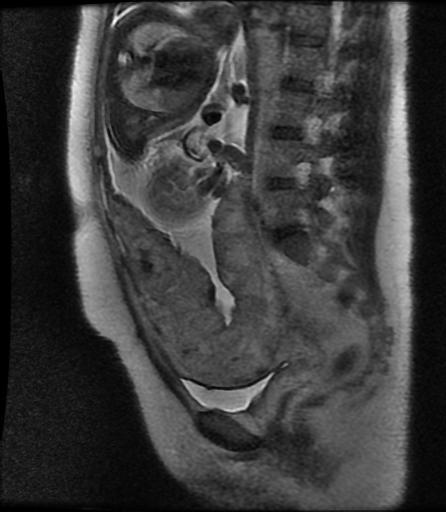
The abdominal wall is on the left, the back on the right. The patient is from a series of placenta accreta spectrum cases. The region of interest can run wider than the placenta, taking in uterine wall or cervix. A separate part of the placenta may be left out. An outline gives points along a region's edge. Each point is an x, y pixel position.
Placental MRI, sagittal, single-shot turbo spin echo (ssh-TSE).
The region of interest for placenta accreta spans about 40% of the picture's height.
Position of the region of interest for placenta accreta: outline (245, 172) (246, 200) (286, 313) (284, 336) (276, 360) (256, 381) (205, 385) (177, 372) (158, 347) (112, 234) (107, 195) (109, 187) (206, 272) (212, 310) (230, 324) (235, 298) (220, 273) (215, 218).